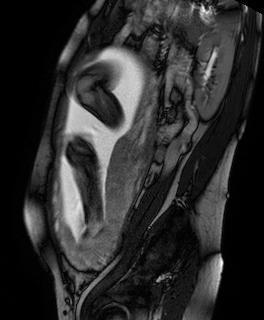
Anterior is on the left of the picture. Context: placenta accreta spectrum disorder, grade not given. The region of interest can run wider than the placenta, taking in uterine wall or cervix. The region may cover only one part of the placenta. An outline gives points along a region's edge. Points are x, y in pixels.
Sagittal MRI of the gravid uterus, BTFE (balanced gradient echo), slices from one side toward the other.
Image 1: placenta accreta region of interest, outline 127,135 155,138 143,184 125,221 115,255 99,273 82,272 72,265 61,249 56,233 57,218 68,228 76,244 88,243 102,232 107,213 108,164 118,140.
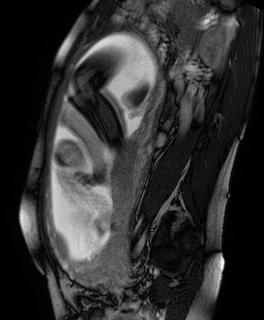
Image 2: region of interest, outline 139,132 147,135 151,152 129,231 129,283 117,291 86,288 68,276 52,248 51,235 57,231 62,236 67,258 78,263 91,262 110,244 114,218 111,170 128,138.
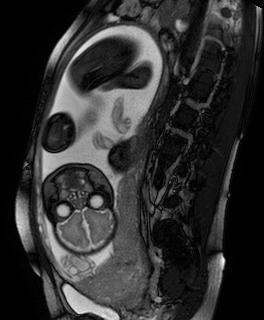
Image 3: region of interest, outline 148,122 155,123 157,127 144,167 139,194 138,229 150,265 146,291 151,311 144,316 124,315 84,294 74,285 92,278 96,268 113,255 120,219 117,210 118,190 123,180 138,164 142,150 140,131.
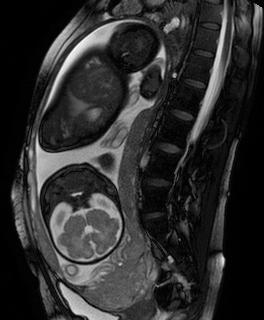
Image 4: region of interest, outline 152,110 154,113 141,145 136,168 136,198 139,229 156,254 159,267 153,290 155,316 129,319 123,314 93,305 63,284 40,252 31,212 33,198 36,198 37,220 70,286 76,290 88,291 114,277 129,256 134,234 134,225 125,215 119,197 118,169 137,119.
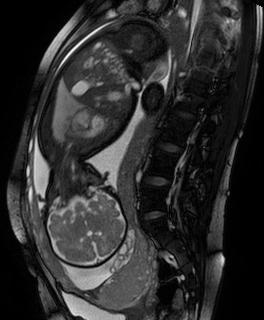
Image 5: region of interest, outline 150,115 157,118 140,173 135,206 138,223 155,246 156,278 153,295 156,303 153,316 126,317 121,311 104,309 58,285 25,227 21,216 20,194 28,185 32,186 39,200 42,229 66,279 82,290 97,287 121,270 131,259 135,248 136,233 122,204 117,179 139,122.
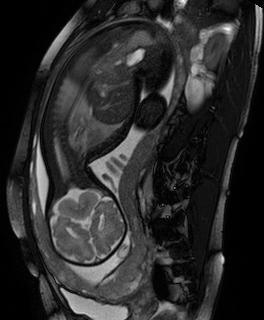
Image 6: region of interest, outline 162,126 159,138 140,170 136,184 142,229 150,244 151,263 147,275 156,300 154,309 148,315 141,315 131,311 127,303 101,302 57,285 38,250 34,231 37,199 48,244 55,255 78,277 93,285 101,282 125,260 133,242 127,213 119,199 122,172 139,141.
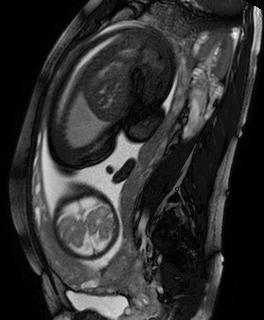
Image 7: region of interest, outline 175,110 175,121 165,151 142,182 131,220 130,231 139,259 140,275 147,288 146,296 132,298 121,294 101,295 70,288 45,258 38,239 36,218 41,201 51,219 58,246 84,267 101,273 111,264 124,237 120,209 124,185 136,169 143,147.
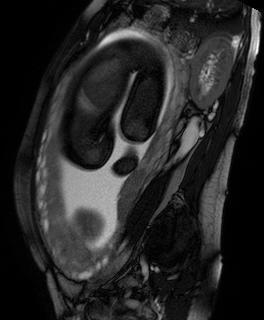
Image 8: region of interest, outline 54,115 52,130 57,144 56,168 62,214 80,241 92,250 105,247 113,237 118,225 122,187 150,148 159,127 163,123 170,133 164,165 153,174 126,213 121,245 103,269 82,280 70,280 58,270 48,255 38,229 33,167.
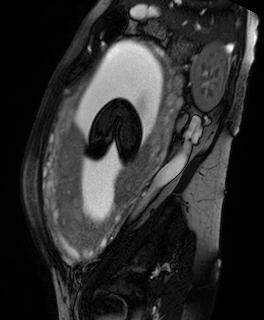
Image 9: region of interest, outline 64,119 80,129 84,141 80,194 87,220 102,221 110,216 116,180 146,140 164,129 168,140 151,181 111,241 94,258 68,264 48,231 41,189 42,159 52,133.
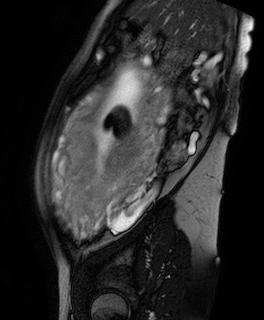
Image 10: region of interest, outline 150,94 164,104 164,110 157,150 145,179 124,196 92,238 73,241 57,218 50,183 50,160 57,144 77,110 82,110 95,140 89,181 93,187 101,186 106,177 106,157 132,135.